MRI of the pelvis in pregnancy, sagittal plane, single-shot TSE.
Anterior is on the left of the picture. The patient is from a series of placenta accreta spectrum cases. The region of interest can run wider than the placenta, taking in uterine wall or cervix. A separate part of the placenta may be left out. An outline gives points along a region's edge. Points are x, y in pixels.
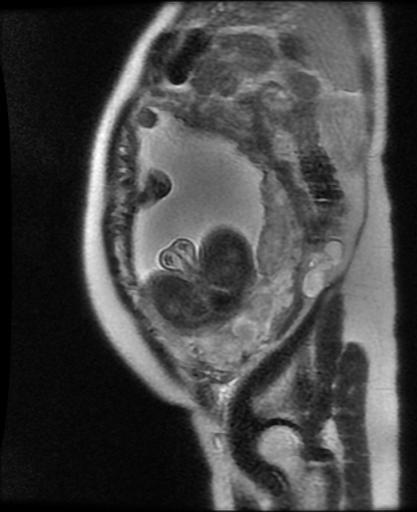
- From top to bottom the placental region of interest covers roughly 40% of the picture.
Placental region of interest: outline 274,167 300,225 299,288 281,330 267,338 229,381 199,376 160,340 142,313 138,291 143,291 149,305 177,334 218,332 233,319 250,313 266,279 257,261 265,227 266,180.